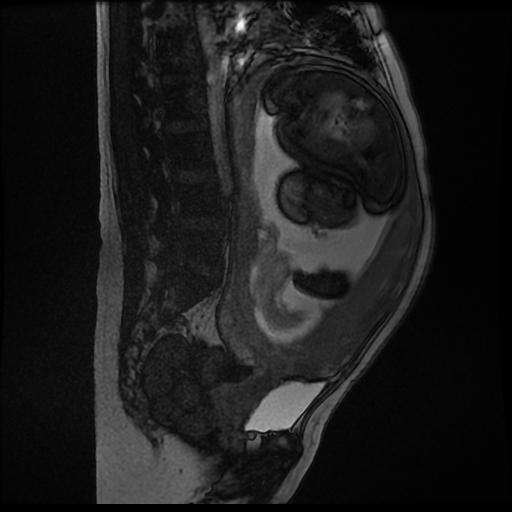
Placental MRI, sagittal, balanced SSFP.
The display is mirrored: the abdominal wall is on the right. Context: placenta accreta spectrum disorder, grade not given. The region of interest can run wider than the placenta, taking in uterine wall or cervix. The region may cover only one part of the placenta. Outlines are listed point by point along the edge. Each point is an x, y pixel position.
The placenta accreta region of interest takes up about 6% of the picture's area.
Placenta accreta region of interest: outline 253,78 230,97 233,257 215,307 216,326 229,351 254,367 250,378 237,382 233,390 241,400 260,395 287,377 324,378 344,365 395,302 411,265 421,217 415,179 377,258 354,290 328,310 304,343 281,349 269,342 257,326 248,284 258,219 250,185.